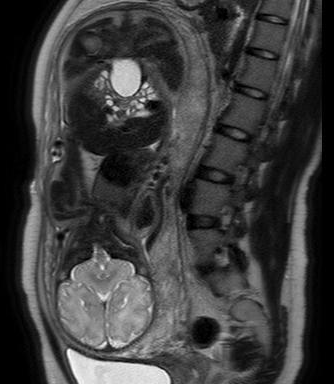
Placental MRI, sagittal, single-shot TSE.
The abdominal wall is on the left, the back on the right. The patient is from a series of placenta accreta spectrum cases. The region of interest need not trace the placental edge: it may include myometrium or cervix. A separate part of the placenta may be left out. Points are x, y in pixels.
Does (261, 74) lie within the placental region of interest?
No.
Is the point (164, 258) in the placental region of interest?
Yes.